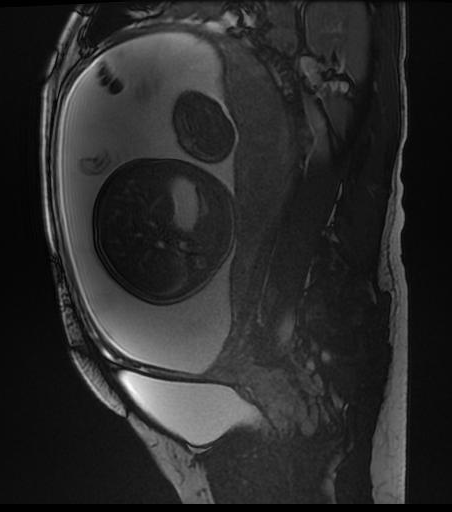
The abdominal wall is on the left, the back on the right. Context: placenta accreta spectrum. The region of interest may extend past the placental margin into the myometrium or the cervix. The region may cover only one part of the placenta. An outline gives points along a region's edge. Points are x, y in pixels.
Placental MRI, sagittal, BTFE (balanced gradient echo).
Measurements: The placental region of interest fills about 8% of the picture. At its thickest the region measures about 15% of its long extent.
Position of the placental region of interest: outline 220,36 252,47 286,104 294,139 295,187 262,287 259,316 264,329 292,349 318,381 317,407 309,415 273,409 245,386 202,377 217,361 233,329 231,270 240,240 235,156 241,135 228,106 226,58.